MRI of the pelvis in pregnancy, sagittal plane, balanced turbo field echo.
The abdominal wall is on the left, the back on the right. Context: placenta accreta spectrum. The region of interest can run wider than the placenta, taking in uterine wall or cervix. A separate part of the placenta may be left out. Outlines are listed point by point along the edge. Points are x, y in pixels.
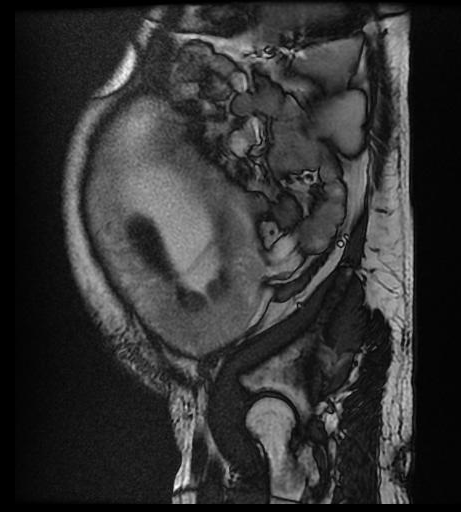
The placenta accreta region of interest fills about 3% of the picture. From top to bottom the region covers roughly 30% of the picture.
Placenta accreta region of interest: outline (239, 205) (259, 241) (261, 291) (250, 323) (222, 344) (187, 354) (151, 328) (130, 297) (128, 270) (137, 261) (188, 311) (204, 311) (236, 276).